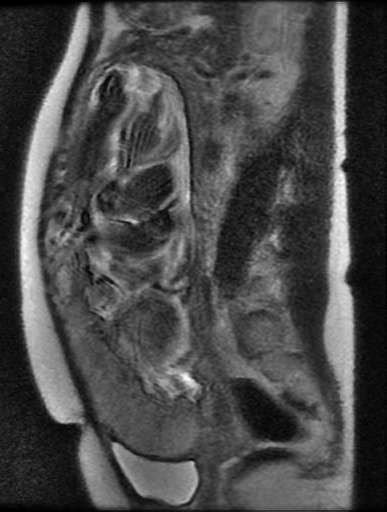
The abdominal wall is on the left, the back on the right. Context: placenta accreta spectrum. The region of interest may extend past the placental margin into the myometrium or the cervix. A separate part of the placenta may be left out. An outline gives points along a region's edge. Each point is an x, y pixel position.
Sagittal MRI of a pregnant patient, single-shot TSE.
Position of the region of interest for placenta accreta: outline 59,241 72,243 82,253 89,270 82,291 84,301 94,308 104,337 132,367 144,391 171,403 182,397 192,404 197,402 206,391 196,374 202,356 206,352 217,356 253,446 244,457 216,463 159,460 139,454 105,426 59,331 47,293 45,254.
From top to bottom the region covers roughly 45% of the picture. It fills about 8% of the picture.